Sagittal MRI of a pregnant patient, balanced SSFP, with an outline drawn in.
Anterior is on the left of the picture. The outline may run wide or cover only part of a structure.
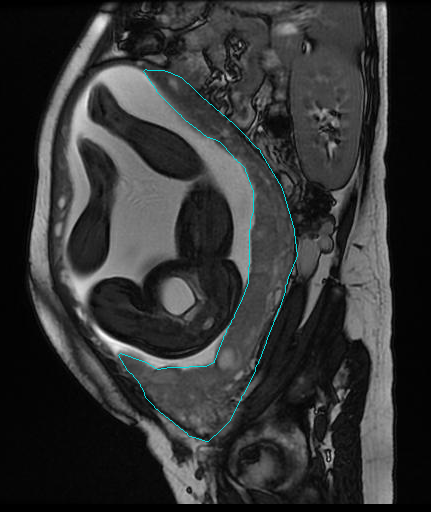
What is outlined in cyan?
The region of interest for placenta accreta. It takes up about 7% of the picture's area.